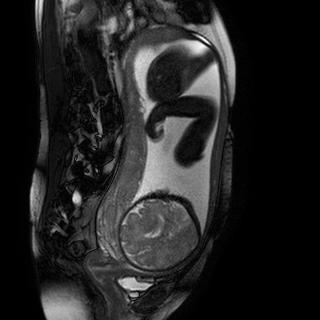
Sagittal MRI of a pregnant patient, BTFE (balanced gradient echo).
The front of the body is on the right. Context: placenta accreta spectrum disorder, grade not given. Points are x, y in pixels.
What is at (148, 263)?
Fetal brain.
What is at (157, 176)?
Amniotic fluid.
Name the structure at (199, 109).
Fetal limb.